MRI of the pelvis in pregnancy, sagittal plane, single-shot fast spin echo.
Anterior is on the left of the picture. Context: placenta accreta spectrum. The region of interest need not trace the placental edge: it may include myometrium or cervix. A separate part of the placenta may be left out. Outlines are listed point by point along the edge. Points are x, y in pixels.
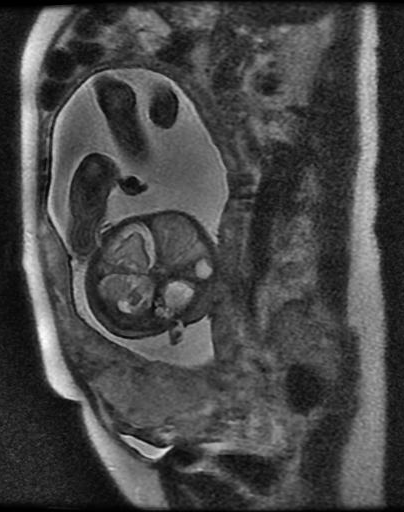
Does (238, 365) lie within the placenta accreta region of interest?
Yes.
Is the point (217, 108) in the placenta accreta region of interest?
No.
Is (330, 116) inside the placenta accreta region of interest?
No, it lies outside the region.
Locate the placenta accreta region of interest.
Placenta accreta region of interest: outline (228, 137) (249, 176) (248, 305) (277, 389) (280, 435) (266, 444) (142, 441) (110, 423) (103, 400) (72, 360) (44, 255) (46, 224) (64, 250) (75, 309) (95, 332) (150, 361) (206, 367) (214, 356) (215, 251) (228, 204).